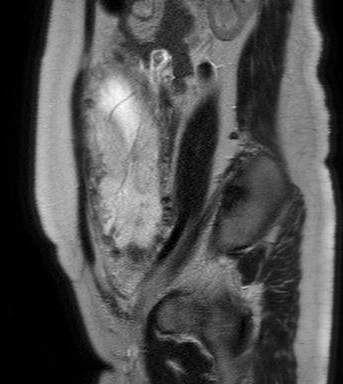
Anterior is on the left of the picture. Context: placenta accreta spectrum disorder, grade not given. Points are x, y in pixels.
Sagittal MRI of a pregnant patient, single-shot turbo spin echo.
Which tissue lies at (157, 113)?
Myometrium.
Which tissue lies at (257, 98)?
Paraspinal muscle.
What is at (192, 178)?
Iliopsoas muscle.
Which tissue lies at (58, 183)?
Subcutaneous fat.
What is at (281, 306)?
Gluteal muscle.